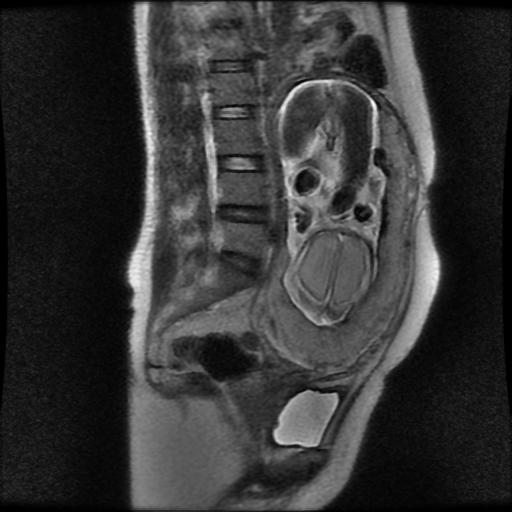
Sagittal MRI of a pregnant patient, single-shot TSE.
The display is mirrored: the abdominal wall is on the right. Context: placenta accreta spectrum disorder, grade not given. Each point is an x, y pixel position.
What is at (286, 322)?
Placenta.
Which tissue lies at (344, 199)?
Fetal trunk.
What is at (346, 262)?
Fetal brain.
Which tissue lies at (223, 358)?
Rectum or sigmoid colon.